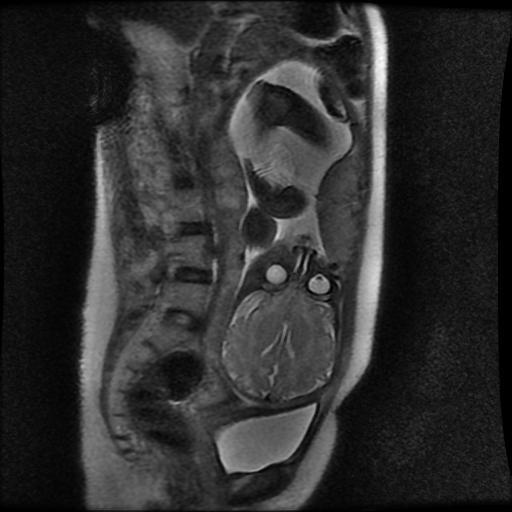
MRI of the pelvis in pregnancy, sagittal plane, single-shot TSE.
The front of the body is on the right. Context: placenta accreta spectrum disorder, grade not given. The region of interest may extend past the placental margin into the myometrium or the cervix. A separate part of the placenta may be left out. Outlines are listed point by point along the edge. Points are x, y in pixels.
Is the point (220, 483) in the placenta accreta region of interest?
No, it lies outside the region.
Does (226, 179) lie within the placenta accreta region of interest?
Yes.
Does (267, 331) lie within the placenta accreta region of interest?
No.
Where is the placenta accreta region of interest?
Placenta accreta region of interest: outline (223, 136) (209, 143) (208, 153) (220, 271) (206, 337) (205, 378) (201, 389) (191, 400) (189, 414) (193, 420) (203, 425) (221, 424) (248, 413) (245, 405) (220, 381) (218, 367) (218, 336) (241, 275) (237, 218) (244, 207) (245, 199) (245, 185) (239, 164).